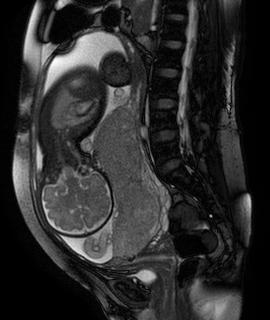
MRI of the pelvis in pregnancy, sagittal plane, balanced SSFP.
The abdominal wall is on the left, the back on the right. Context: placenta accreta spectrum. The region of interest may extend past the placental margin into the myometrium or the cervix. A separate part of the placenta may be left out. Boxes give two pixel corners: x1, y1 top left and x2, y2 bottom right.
At its thickest the region of interest for placenta accreta measures about 35% of its long extent.
{"region of interest for placenta accreta": "box x1=93 y1=106 x2=176 y2=271"}